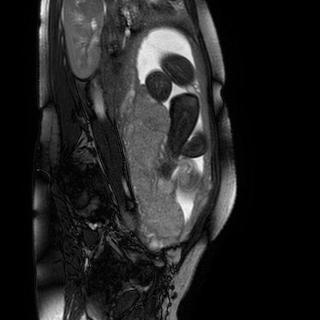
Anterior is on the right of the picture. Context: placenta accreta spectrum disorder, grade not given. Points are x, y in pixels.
Sagittal MRI of the gravid uterus, balanced turbo field echo.
{"maternal kidney": "(78, 24)", "amniotic fluid": "(157, 43)", "fetal limb": "(182, 73), (187, 114) and (175, 146)", "paraspinal muscle": "(70, 107) and (68, 141)", "placenta": "(148, 195)"}